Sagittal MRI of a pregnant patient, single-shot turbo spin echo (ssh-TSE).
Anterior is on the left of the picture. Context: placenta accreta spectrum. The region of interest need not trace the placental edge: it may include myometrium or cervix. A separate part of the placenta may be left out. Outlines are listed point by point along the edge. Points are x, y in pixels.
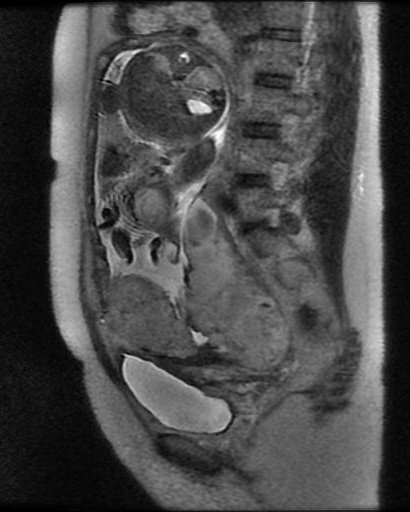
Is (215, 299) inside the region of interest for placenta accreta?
Yes.
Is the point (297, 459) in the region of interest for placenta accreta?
No, it lies outside the region.
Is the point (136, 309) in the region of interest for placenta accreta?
Yes.
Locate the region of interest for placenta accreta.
Region of interest for placenta accreta: outline 206,185 215,190 258,286 290,329 291,376 257,400 210,397 157,365 107,326 97,303 109,277 147,276 194,342 207,343 185,314 192,274 185,220.